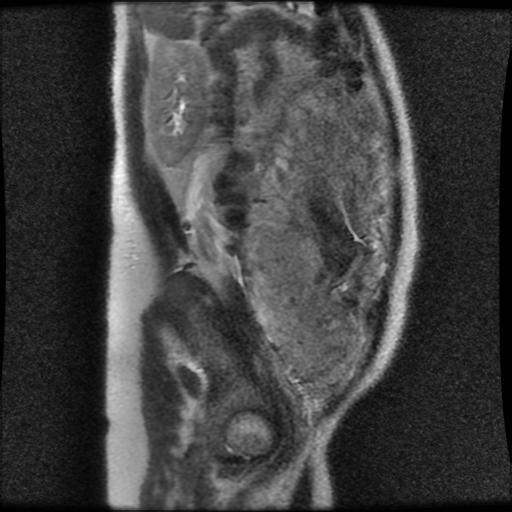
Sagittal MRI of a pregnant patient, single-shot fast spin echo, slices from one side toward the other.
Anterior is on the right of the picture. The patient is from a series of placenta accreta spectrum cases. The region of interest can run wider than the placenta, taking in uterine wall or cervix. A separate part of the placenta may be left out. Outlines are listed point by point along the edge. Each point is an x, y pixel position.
Image 1: placenta accreta region of interest, outline (268, 168) (243, 232) (247, 293) (284, 363) (316, 392) (356, 370) (368, 331) (362, 309) (343, 290) (310, 275) (312, 245) (288, 187).
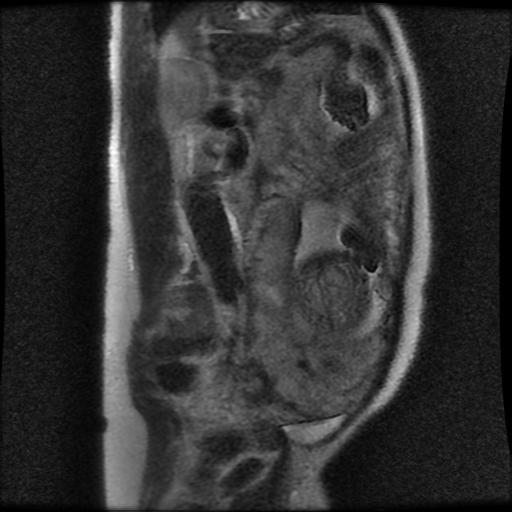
Image 2: region of interest, outline (278, 194) (259, 205) (242, 240) (244, 336) (263, 397) (289, 412) (317, 416) (365, 397) (382, 350) (380, 335) (328, 338) (303, 331) (289, 318) (286, 289) (300, 224) (294, 202).
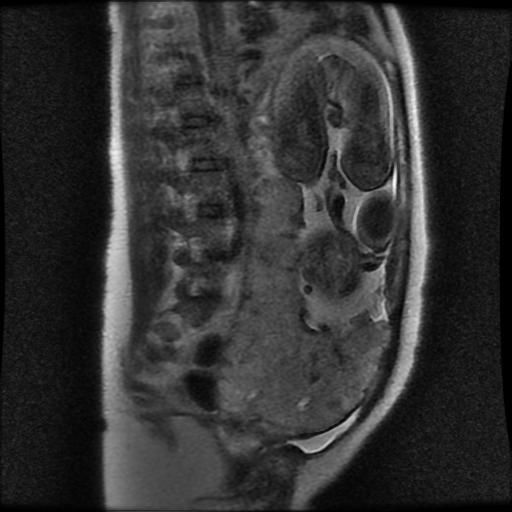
Image 3: region of interest, outline (273, 178) (254, 183) (244, 290) (220, 371) (221, 403) (230, 428) (298, 436) (341, 422) (363, 400) (389, 332) (386, 320) (324, 333) (304, 327) (292, 262) (300, 197) (293, 180).
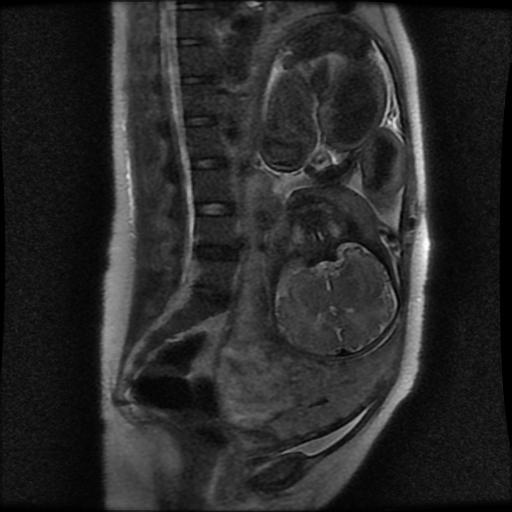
Image 4: region of interest, outline (257, 168) (243, 180) (243, 249) (219, 370) (226, 423) (239, 449) (295, 446) (359, 412) (388, 376) (400, 326) (399, 317) (381, 344) (332, 363) (292, 357) (270, 336) (268, 269) (277, 201).
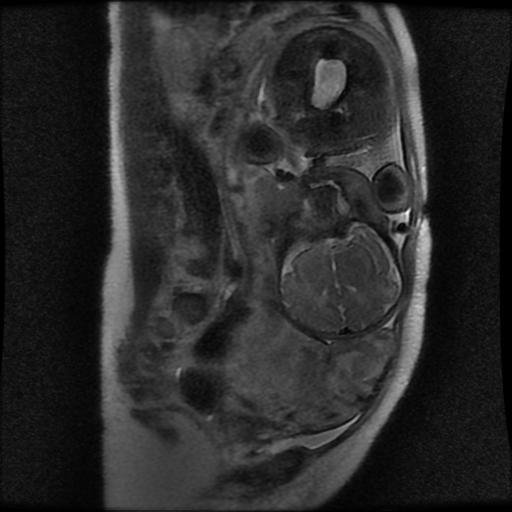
Image 5: region of interest, outline (259, 168) (242, 168) (235, 179) (250, 290) (223, 372) (229, 427) (238, 437) (269, 439) (334, 430) (354, 416) (368, 393) (391, 332) (325, 343) (286, 324) (275, 306) (274, 238) (262, 209) (270, 187).
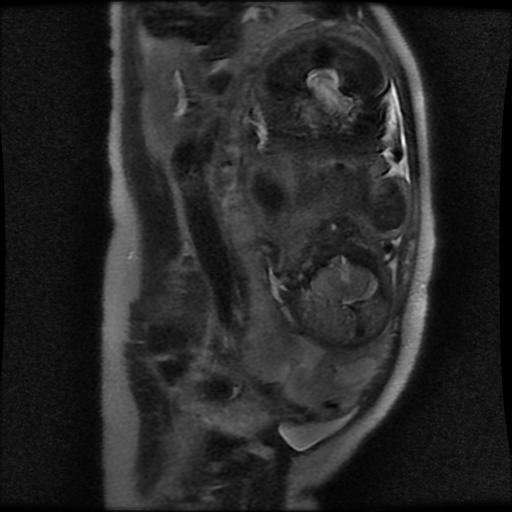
Image 6: region of interest, outline (223, 181) (220, 211) (237, 248) (239, 285) (247, 312) (247, 387) (257, 403) (300, 421) (333, 418) (352, 409) (387, 365) (397, 315) (388, 341) (339, 351) (306, 341) (292, 331) (271, 294) (268, 269) (249, 211) (234, 183).
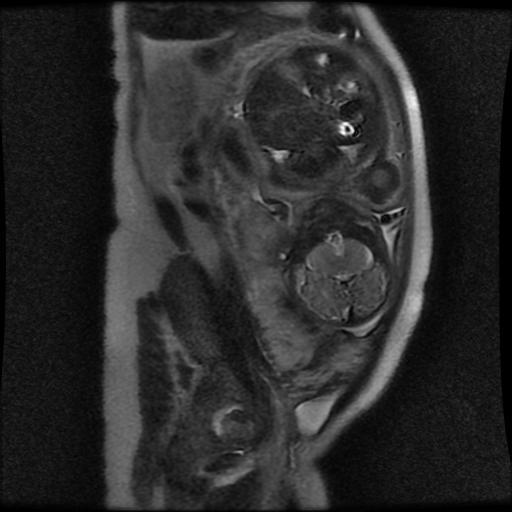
Image 7: region of interest, outline (219, 175) (214, 182) (220, 216) (260, 348) (278, 391) (289, 403) (351, 378) (362, 369) (370, 337) (317, 326) (309, 320) (289, 293) (282, 271) (286, 234) (269, 213).
The region is largest on image 3.